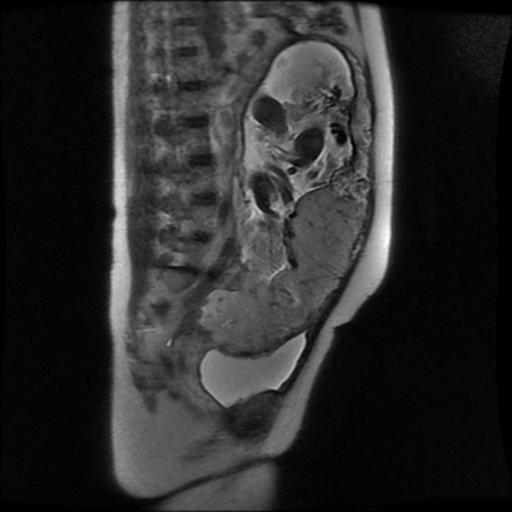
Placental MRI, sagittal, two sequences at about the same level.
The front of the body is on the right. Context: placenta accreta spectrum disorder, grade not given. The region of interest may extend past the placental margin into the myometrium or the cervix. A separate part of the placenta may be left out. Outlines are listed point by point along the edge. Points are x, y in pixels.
Image 1, single-shot turbo spin echo (ssh-TSE): region of interest for placenta accreta, outline (358, 174) (303, 198) (294, 220) (300, 260) (266, 288) (241, 263) (235, 235) (179, 332) (230, 356) (264, 357) (310, 327) (363, 235) (367, 193).
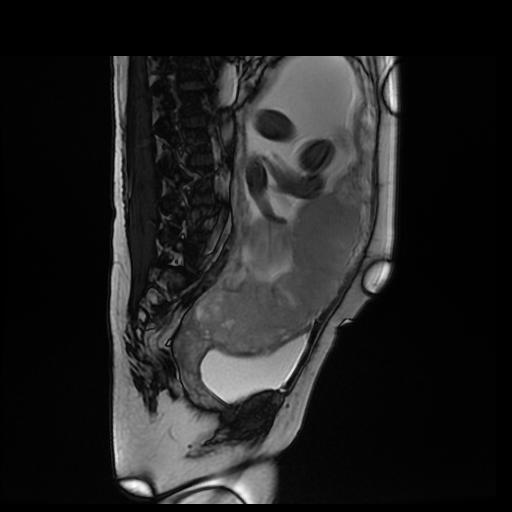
Image 2, balanced turbo field echo: region of interest, outline (236, 158) (231, 182) (235, 231) (228, 259) (218, 279) (183, 314) (171, 342) (185, 366) (198, 364) (210, 349) (234, 357) (266, 356) (306, 332) (336, 293) (371, 234) (372, 214) (359, 200) (333, 193) (317, 196) (296, 214) (294, 262) (285, 276) (266, 286) (250, 275) (243, 261) (249, 210).